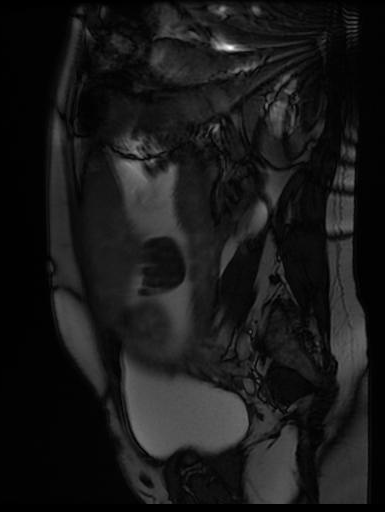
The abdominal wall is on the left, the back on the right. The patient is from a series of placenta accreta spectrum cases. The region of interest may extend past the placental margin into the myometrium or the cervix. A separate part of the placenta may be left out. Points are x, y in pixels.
Sagittal MRI of a pregnant patient.
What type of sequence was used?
Balanced turbo field echo.
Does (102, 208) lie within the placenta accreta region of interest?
Yes, it is inside.